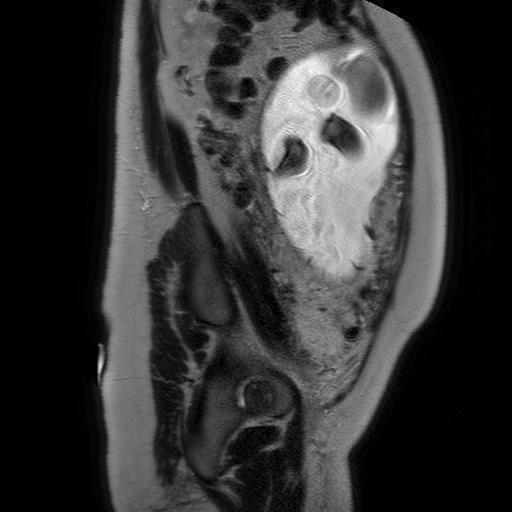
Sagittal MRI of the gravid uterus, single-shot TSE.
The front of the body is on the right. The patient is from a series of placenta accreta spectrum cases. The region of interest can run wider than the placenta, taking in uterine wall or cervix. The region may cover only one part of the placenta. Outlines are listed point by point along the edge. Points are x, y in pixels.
Placenta accreta region of interest: outline 392,184 377,196 373,251 367,268 344,278 318,275 294,247 268,203 257,209 267,256 293,322 313,355 340,352 365,325 385,291 397,249 398,211.
Measurements: The region takes up about 4% of the picture's area. From top to bottom the region covers roughly 35% of the picture.